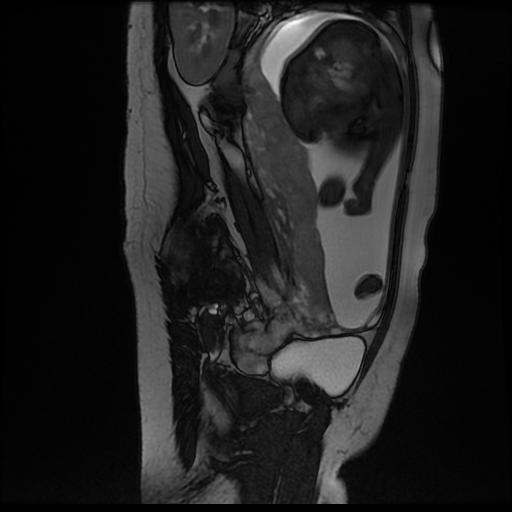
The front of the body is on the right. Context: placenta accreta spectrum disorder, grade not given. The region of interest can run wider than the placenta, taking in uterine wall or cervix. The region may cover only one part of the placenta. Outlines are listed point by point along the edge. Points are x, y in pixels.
Sagittal MRI of the gravid uterus, balanced steady-state free precession.
The placental region of interest spans about 50% of the picture's height. It takes up about 4% of the picture's area.
{"placental region of interest": "outline 260,70 245,89 245,150 260,182 291,320 306,337 338,335 344,332 327,304 304,151"}